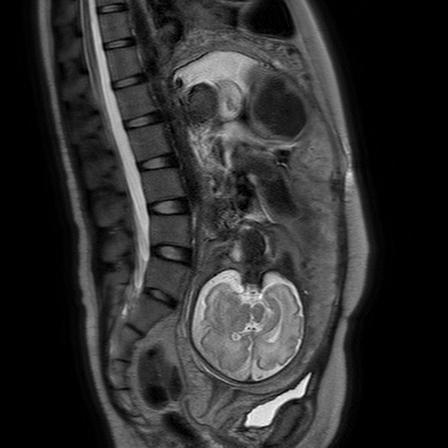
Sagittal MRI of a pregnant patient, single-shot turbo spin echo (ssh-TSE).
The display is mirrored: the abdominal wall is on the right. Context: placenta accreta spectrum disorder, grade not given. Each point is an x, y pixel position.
Position of the amniotic fluid: (224, 66).
Position of the placenta: (304, 173).
Position of the fetal brain: (225, 316).
Position of the rectum or sigmoid colon: (156, 393).